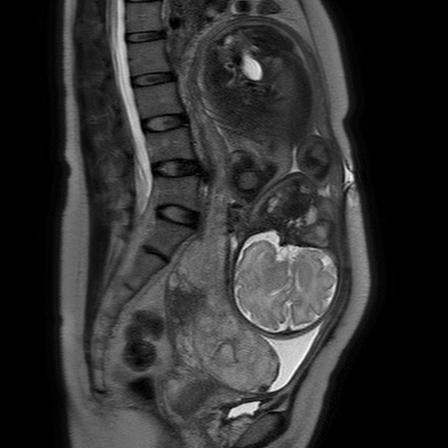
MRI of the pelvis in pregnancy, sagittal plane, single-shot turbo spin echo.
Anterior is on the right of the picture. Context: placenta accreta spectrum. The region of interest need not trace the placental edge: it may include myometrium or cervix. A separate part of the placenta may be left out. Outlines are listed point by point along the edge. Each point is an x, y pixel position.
Placenta accreta region of interest: outline (207, 124) (203, 128) (212, 153) (214, 183) (203, 232) (177, 259) (169, 276) (167, 297) (177, 365) (168, 374) (164, 396) (177, 422) (198, 418) (238, 395) (258, 392) (277, 376) (278, 370) (274, 351) (234, 317) (225, 293) (224, 153) (220, 138).
- The region is at most about 30% as thick as it is long.